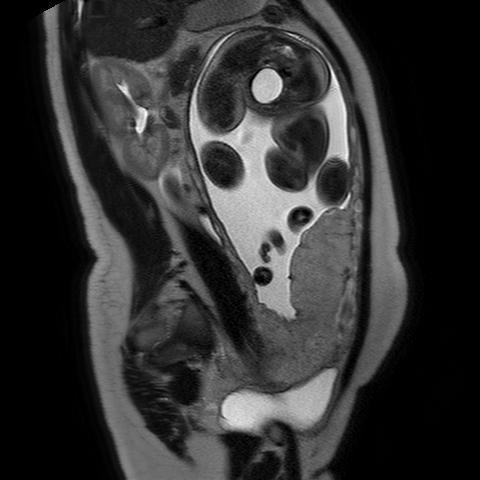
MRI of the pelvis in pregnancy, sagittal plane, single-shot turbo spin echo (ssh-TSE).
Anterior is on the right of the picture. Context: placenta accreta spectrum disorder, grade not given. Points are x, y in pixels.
Position of the fetal trunk: (244, 57).
Position of the paraspinal muscle: (125, 202).
Position of the amniotic fluid: (257, 205).
Position of the placenta: (309, 293) and (274, 353).
Position of the subcutaneous fat: (114, 294).
Position of the gluteal muscle: (147, 395).
Position of the maternal bladder: (285, 408).
Position of the pubic bone: (242, 448).